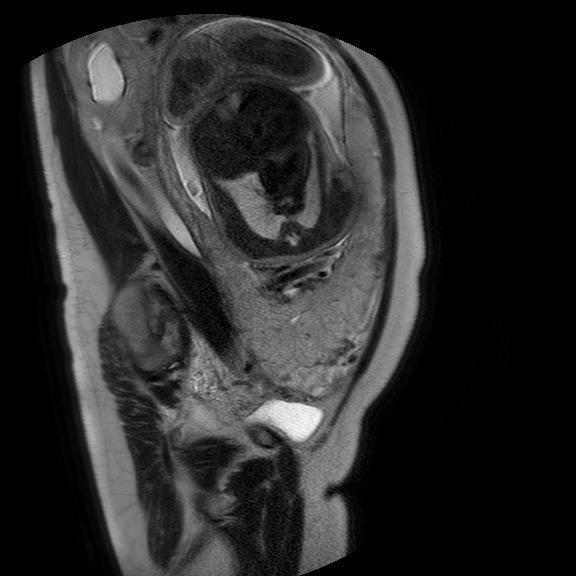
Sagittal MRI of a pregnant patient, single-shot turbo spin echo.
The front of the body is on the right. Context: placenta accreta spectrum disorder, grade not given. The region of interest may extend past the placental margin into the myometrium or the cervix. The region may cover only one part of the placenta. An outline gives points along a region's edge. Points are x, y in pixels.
- The placenta accreta region of interest fills about 6% of the picture.
Position of the placenta accreta region of interest: outline (345, 73) (345, 137) (363, 203) (331, 277) (290, 303) (270, 299) (206, 219) (193, 209) (183, 215) (251, 365) (278, 396) (316, 399) (347, 373) (375, 329) (387, 215) (381, 152) (361, 86).